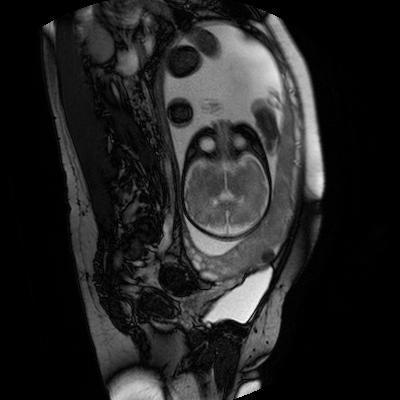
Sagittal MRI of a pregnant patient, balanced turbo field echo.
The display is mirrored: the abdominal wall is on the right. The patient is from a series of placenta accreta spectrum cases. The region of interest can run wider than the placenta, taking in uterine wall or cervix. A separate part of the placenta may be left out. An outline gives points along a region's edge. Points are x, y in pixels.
Region of interest for placenta accreta: outline (293, 93) (287, 93) (276, 198) (265, 222) (241, 245) (221, 257) (207, 257) (199, 252) (183, 228) (183, 240) (191, 262) (200, 277) (208, 282) (228, 278) (259, 266) (277, 251) (291, 218) (298, 184) (301, 128) (299, 108).
Measurements: The region takes up about 3% of the picture's area. It spans about 45% of the picture's height.